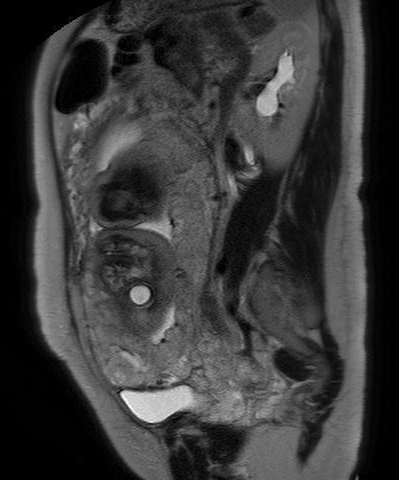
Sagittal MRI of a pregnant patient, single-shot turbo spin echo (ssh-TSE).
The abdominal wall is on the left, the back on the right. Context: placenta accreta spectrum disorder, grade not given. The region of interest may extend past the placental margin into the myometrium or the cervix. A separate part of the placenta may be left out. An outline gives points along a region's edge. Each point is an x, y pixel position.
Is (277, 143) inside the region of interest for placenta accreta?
No, it lies outside the region.
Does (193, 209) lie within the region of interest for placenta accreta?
Yes.
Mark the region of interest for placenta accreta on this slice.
Region of interest for placenta accreta: outline (155, 110) (186, 117) (203, 134) (213, 159) (215, 216) (198, 296) (213, 344) (191, 379) (145, 392) (116, 389) (99, 370) (91, 352) (80, 260) (85, 231) (92, 280) (132, 333) (149, 341) (163, 337) (174, 318) (179, 265) (171, 220) (174, 178) (139, 128) (143, 111).